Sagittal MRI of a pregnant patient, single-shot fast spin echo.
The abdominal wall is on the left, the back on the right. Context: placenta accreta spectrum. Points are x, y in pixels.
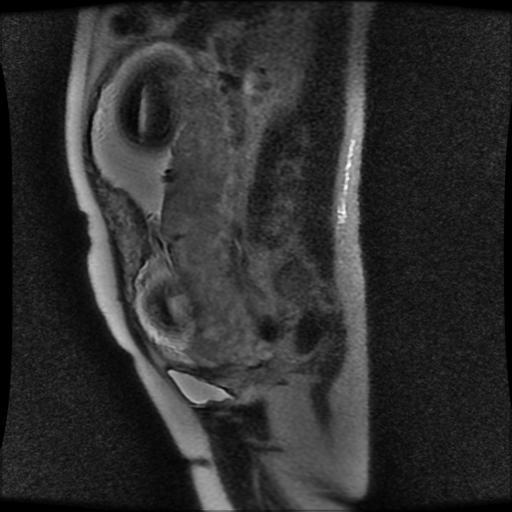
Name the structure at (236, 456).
Hip or thigh muscle.
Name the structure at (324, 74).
Paraspinal muscle.
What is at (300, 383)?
Gluteal muscle.
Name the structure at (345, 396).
Subcutaneous fat.
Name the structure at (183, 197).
Placenta.